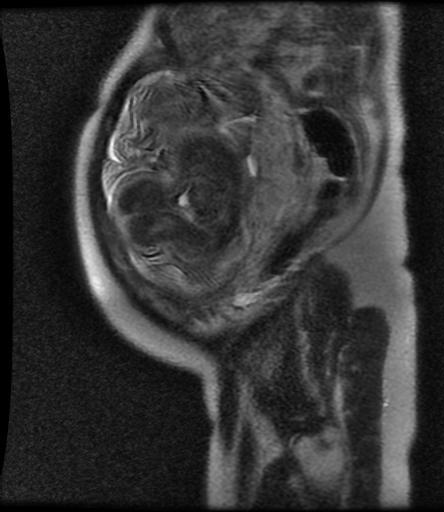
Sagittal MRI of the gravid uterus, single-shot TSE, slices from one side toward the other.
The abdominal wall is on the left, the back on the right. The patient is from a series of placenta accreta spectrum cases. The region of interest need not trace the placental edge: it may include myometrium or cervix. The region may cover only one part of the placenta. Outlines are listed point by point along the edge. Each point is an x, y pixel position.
Image 1: region of interest for placenta accreta, outline (273, 81) (302, 133) (310, 172) (302, 210) (273, 252) (257, 262) (247, 220) (260, 189) (257, 137).
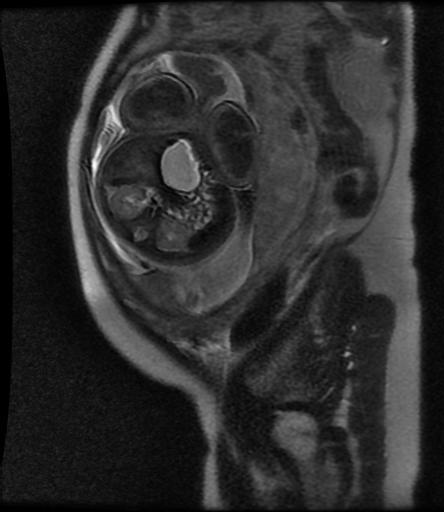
Image 2: region of interest, outline (252, 52) (282, 73) (303, 107) (316, 146) (308, 210) (284, 253) (256, 277) (262, 127) (233, 60).
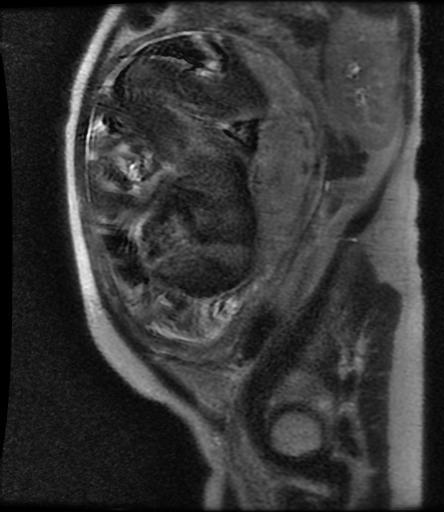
Image 3: region of interest, outline (231, 33) (271, 46) (294, 71) (311, 100) (322, 139) (323, 186) (273, 298) (251, 319) (224, 364) (203, 364) (197, 363) (227, 330) (259, 272) (255, 189) (271, 102) (268, 90) (249, 69).
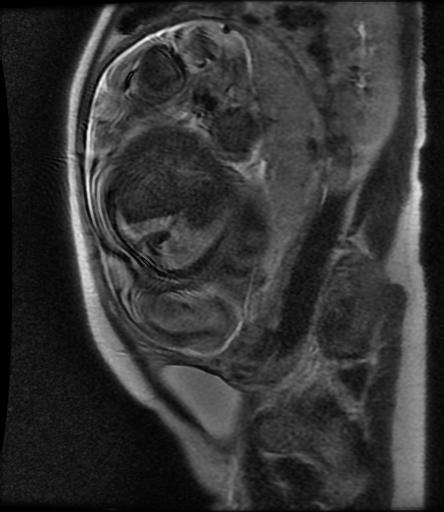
Image 4: region of interest, outline (253, 30) (275, 34) (297, 61) (314, 95) (323, 128) (324, 177) (321, 201) (284, 293) (270, 359) (257, 376) (242, 385) (201, 366) (227, 351) (237, 338) (253, 304) (253, 277) (275, 240) (266, 184) (265, 112) (250, 42).
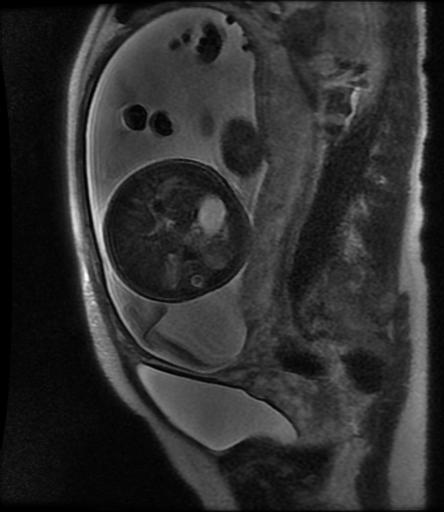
Image 5: region of interest, outline (242, 14) (256, 15) (277, 30) (311, 102) (314, 137) (310, 170) (287, 241) (279, 293) (284, 328) (276, 357) (285, 373) (312, 379) (316, 404) (308, 420) (289, 417) (268, 401) (215, 377) (238, 361) (245, 346) (243, 284) (253, 257) (258, 203) (271, 166) (263, 148) (255, 101) (258, 59).
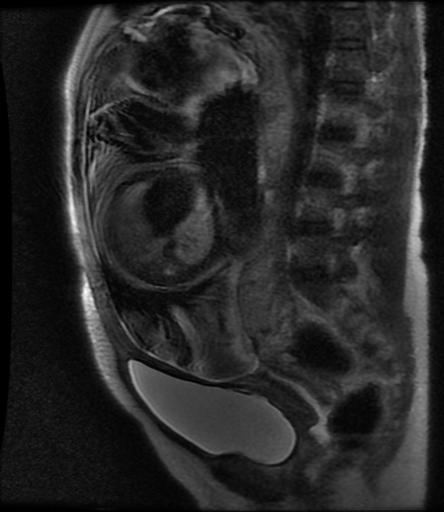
Image 6: region of interest, outline (254, 33) (269, 33) (296, 59) (306, 114) (286, 223) (285, 267) (293, 308) (288, 355) (339, 389) (339, 397) (328, 412) (314, 423) (301, 420) (269, 396) (238, 384) (256, 371) (258, 360) (257, 342) (245, 326) (238, 294) (242, 271) (267, 248) (274, 233) (261, 77) (238, 44) (245, 35).
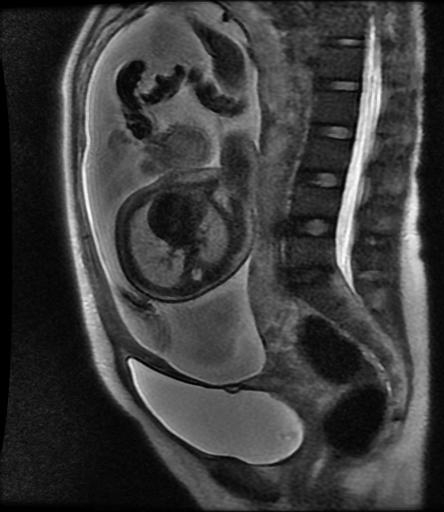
Image 7: region of interest, outline (238, 14) (264, 14) (281, 28) (293, 52) (304, 96) (301, 138) (285, 178) (276, 269) (298, 321) (300, 353) (326, 386) (322, 407) (308, 408) (288, 401) (269, 391) (263, 381) (269, 349) (258, 326) (250, 279) (259, 236) (265, 112) (249, 27) (242, 26).
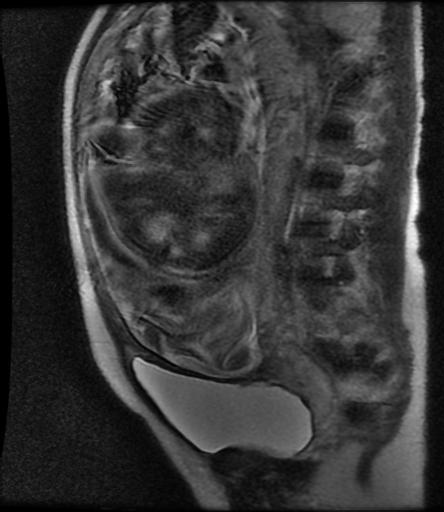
Image 8: region of interest, outline (246, 13) (276, 18) (297, 46) (302, 68) (306, 87) (303, 135) (281, 262) (301, 342) (330, 377) (330, 404) (302, 397) (255, 373) (262, 361) (258, 286) (268, 121).
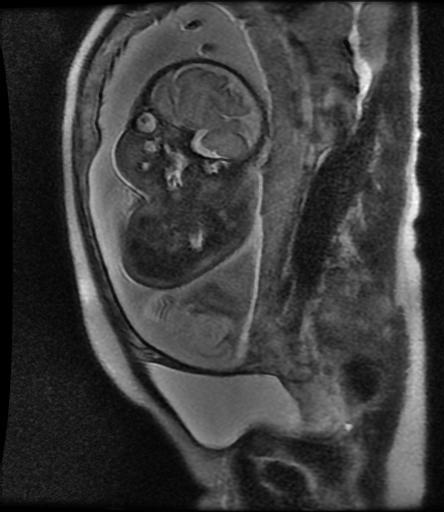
Image 9: region of interest, outline (256, 13) (274, 15) (283, 24) (312, 70) (311, 168) (286, 267) (278, 361) (268, 372) (249, 370) (275, 139) (275, 104) (266, 70) (244, 22).
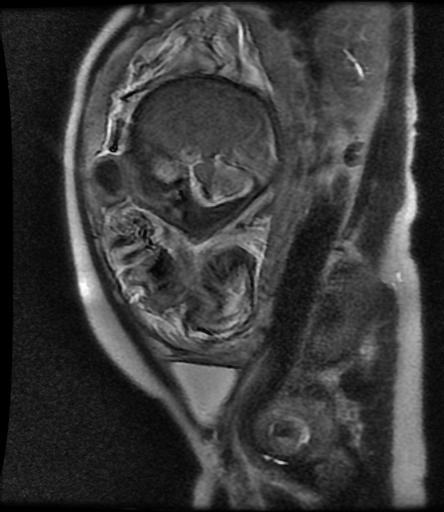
Image 10: region of interest, outline (268, 11) (289, 28) (312, 63) (317, 118) (313, 184) (293, 234) (260, 351) (246, 367) (201, 362) (206, 349) (247, 331) (259, 309) (262, 269) (274, 214) (284, 192) (287, 136) (249, 23) (249, 18).
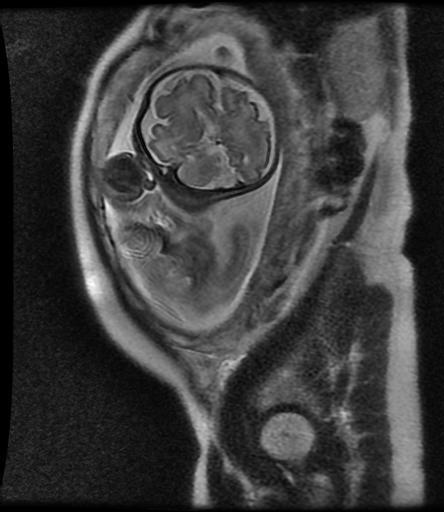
Image 11: region of interest, outline (259, 26) (309, 64) (321, 100) (311, 241) (302, 275) (269, 327) (240, 352) (209, 353) (201, 351) (223, 336) (254, 283) (286, 165) (281, 108) (249, 65) (251, 33).